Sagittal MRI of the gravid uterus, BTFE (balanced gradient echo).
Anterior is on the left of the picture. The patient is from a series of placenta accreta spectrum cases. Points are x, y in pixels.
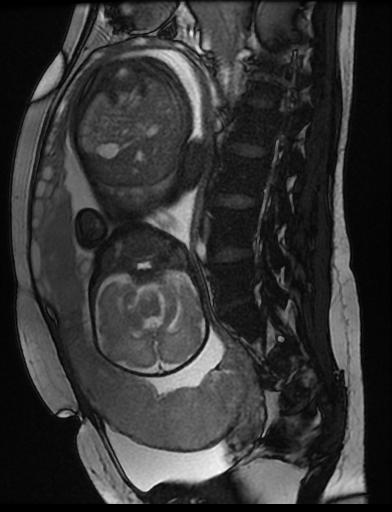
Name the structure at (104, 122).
Fetal trunk.
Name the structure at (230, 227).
Maternal vertebral body.
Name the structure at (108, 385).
Placenta.